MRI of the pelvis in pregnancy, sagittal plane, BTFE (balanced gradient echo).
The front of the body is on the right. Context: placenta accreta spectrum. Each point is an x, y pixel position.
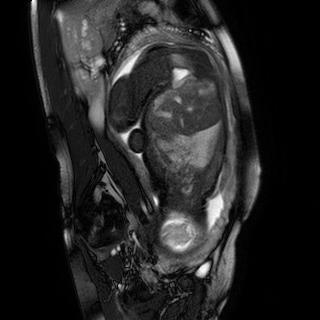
Fetal limb: (155, 74).
Fetal trunk: (177, 125).
Placenta: (230, 182).
Fetal brain: (180, 233).
Myometrium: (176, 262).